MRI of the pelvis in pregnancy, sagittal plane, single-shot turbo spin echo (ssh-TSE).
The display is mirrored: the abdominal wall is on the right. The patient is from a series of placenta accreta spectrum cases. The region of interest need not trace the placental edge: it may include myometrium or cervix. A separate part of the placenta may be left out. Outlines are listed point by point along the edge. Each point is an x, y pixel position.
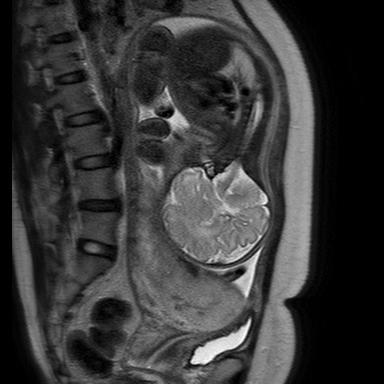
Position of the placenta accreta region of interest: outline (128, 155) (127, 263) (143, 317) (124, 355) (133, 366) (157, 371) (167, 369) (182, 351) (233, 320) (248, 298) (230, 281) (186, 267) (164, 248) (150, 215) (156, 174).
The region spans about 55% of the picture's height.